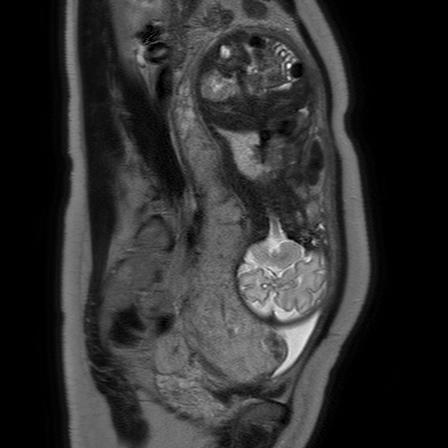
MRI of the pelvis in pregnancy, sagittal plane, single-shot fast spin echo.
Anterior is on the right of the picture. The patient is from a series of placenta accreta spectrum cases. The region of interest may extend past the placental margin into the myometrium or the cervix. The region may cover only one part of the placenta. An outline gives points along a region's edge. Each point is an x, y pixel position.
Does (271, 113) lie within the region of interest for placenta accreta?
No.
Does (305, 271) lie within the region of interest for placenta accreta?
No.
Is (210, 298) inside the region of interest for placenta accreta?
Yes, it is inside.
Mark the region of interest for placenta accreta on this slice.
Region of interest for placenta accreta: outline (185, 77) (174, 113) (187, 179) (200, 200) (185, 297) (187, 343) (202, 368) (226, 382) (243, 381) (276, 367) (286, 345) (234, 295) (229, 265) (240, 239) (242, 209) (218, 172) (217, 154) (204, 136).